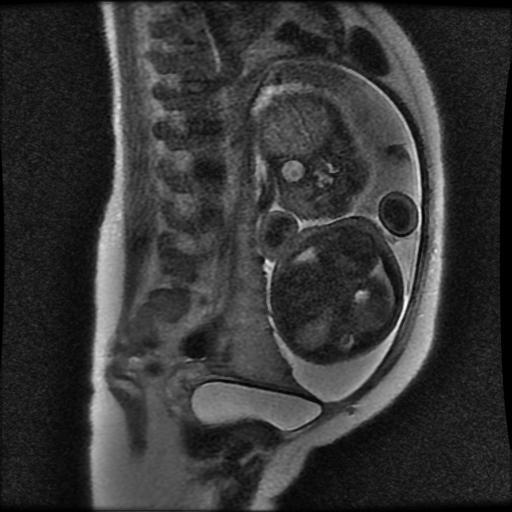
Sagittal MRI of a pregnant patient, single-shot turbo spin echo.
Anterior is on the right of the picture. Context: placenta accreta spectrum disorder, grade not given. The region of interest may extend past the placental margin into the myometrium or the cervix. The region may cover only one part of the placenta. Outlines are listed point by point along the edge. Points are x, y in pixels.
{"region of interest for placenta accreta": "outline (246, 186) (235, 235) (234, 292) (225, 317) (212, 328) (208, 366) (218, 375) (243, 382) (303, 389) (274, 346) (253, 232) (251, 194)"}
The region spans about 40% of the picture's height. It is at most about 30% as thick as it is long.